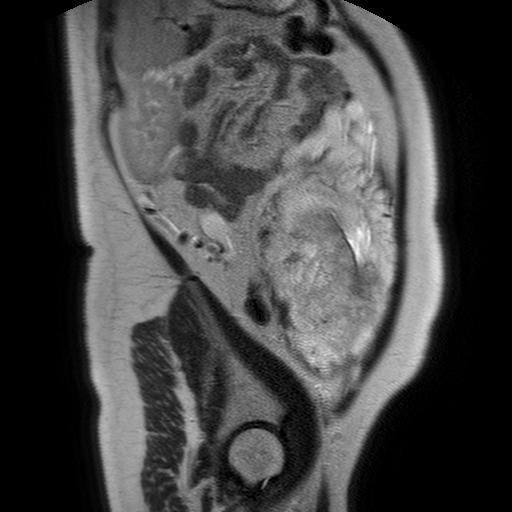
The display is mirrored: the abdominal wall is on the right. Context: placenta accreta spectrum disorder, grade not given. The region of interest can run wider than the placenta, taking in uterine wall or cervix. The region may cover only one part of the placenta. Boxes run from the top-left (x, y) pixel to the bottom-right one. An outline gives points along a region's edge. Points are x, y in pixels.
Placental MRI, sagittal, single-shot turbo spin echo (ssh-TSE), slices from one side toward the other.
Image 1: placenta accreta region of interest, box (254, 188) to (390, 372).
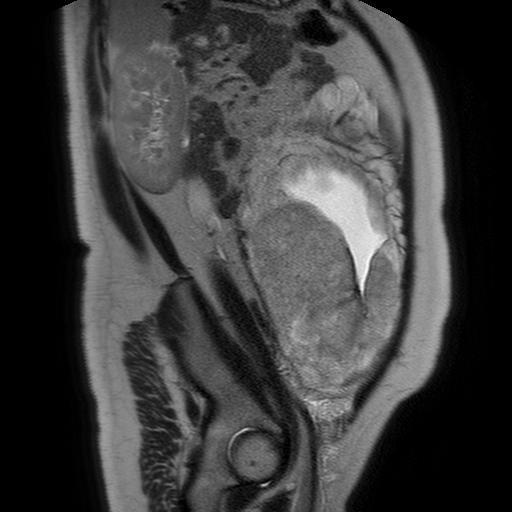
Image 2: region of interest, box (240, 187) to (404, 395).
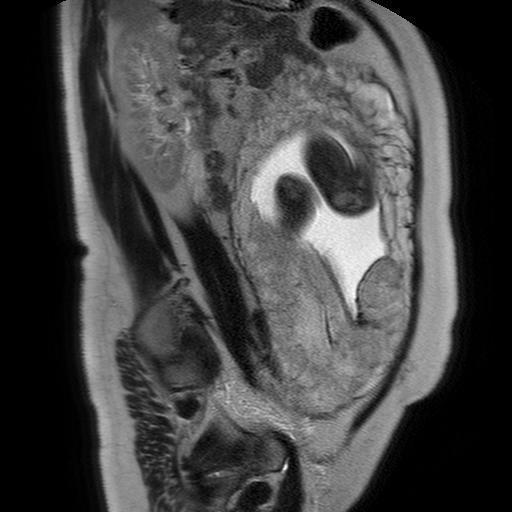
Image 3: region of interest, outline 236,191 244,268 275,343 270,375 290,406 313,416 342,409 379,379 404,340 411,280 403,252 394,247 363,273 358,314 351,318 331,267 265,223.
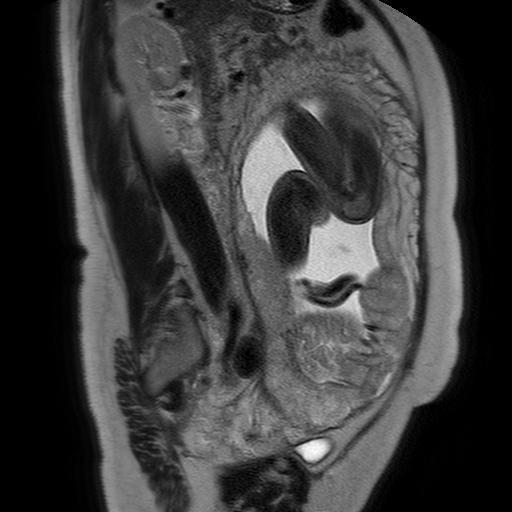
Image 4: region of interest, outline 230,177 237,236 263,330 266,398 298,429 330,428 370,402 401,369 415,324 418,288 407,236 391,217 377,212 379,268 371,275 362,302 376,359 362,379 344,385 318,385 293,367 288,283 271,250 255,235 243,214.
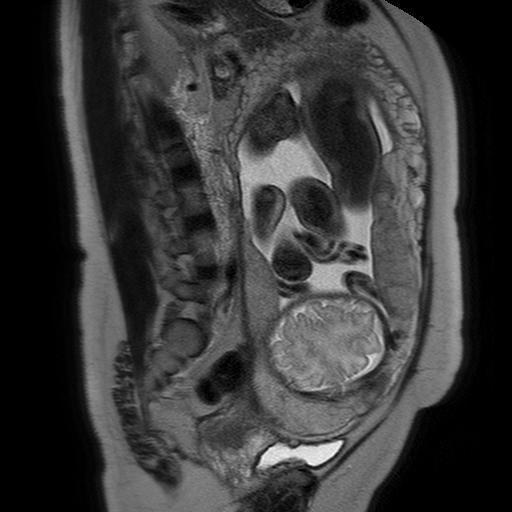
Image 5: region of interest, outline 383,161 372,240 385,317 395,334 391,356 360,393 299,399 279,379 265,348 276,292 240,222 251,363 241,396 197,423 211,445 244,457 282,438 322,440 341,433 389,393 410,348 420,239 417,206.
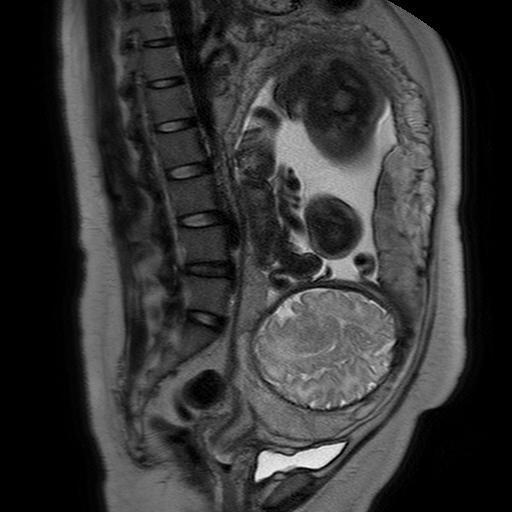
Image 6: region of interest, outline 393,151 375,201 375,240 384,279 407,311 413,328 413,342 401,366 373,397 350,412 306,414 273,396 253,358 254,326 264,287 248,247 233,356 236,381 205,427 215,453 241,454 264,441 295,447 328,440 377,417 399,384 421,336 427,309 433,195 430,179 416,162.
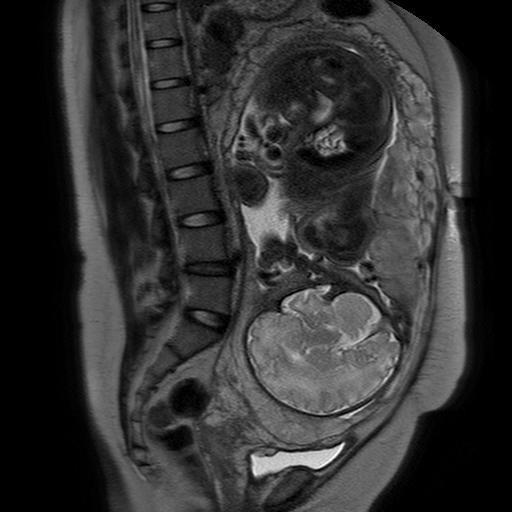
Image 7: region of interest, outline 396,140 385,165 371,239 378,276 387,290 407,305 411,319 401,366 345,424 298,415 271,401 257,385 240,345 254,276 249,246 240,305 222,349 207,409 213,422 235,425 258,445 320,445 394,393 424,314 423,264 435,196 432,163 409,142.
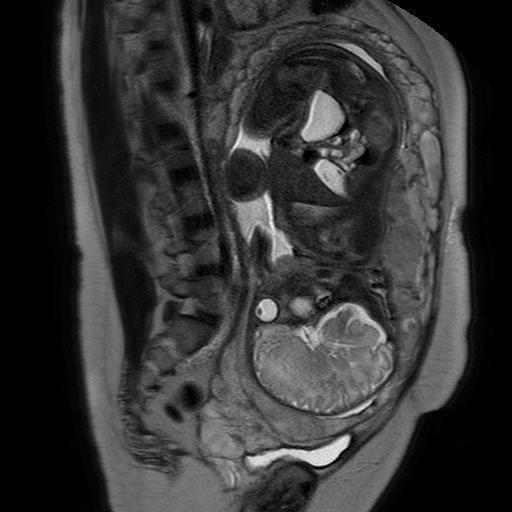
Image 8: region of interest, outline 401,150 389,182 385,209 390,224 384,246 398,333 397,372 361,413 338,420 297,413 260,388 246,359 245,343 253,270 239,253 247,283 216,369 216,386 286,444 305,447 347,431 385,402 414,358 430,309 432,245 414,172.
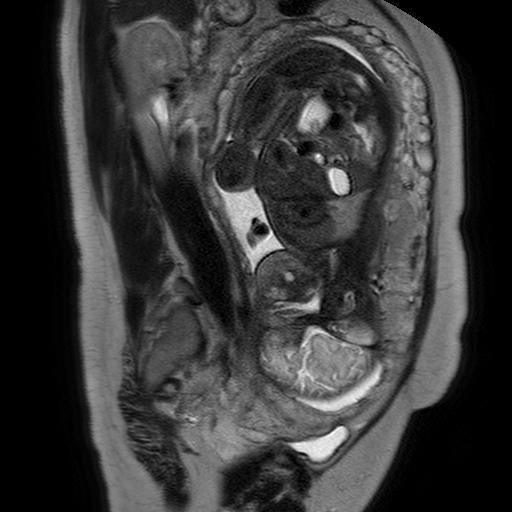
Image 9: region of interest, outline 396,160 381,265 384,371 377,385 341,415 318,412 291,400 242,354 240,393 257,414 292,428 324,431 373,399 393,370 413,331 427,223 415,179.
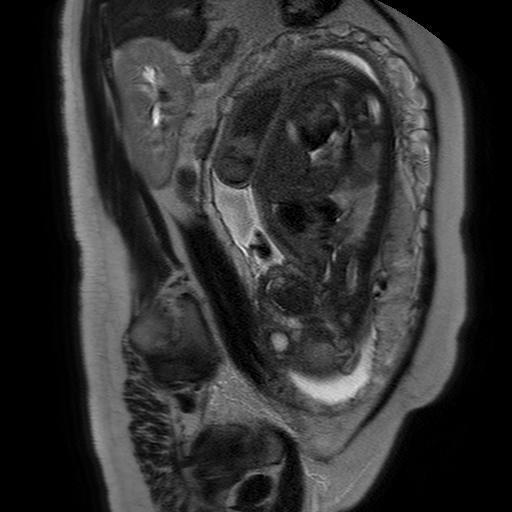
Image 10: region of interest, outline 400,172 397,211 384,257 378,367 361,391 342,403 318,401 277,373 275,392 296,409 322,412 346,407 376,387 415,325 425,234 417,186.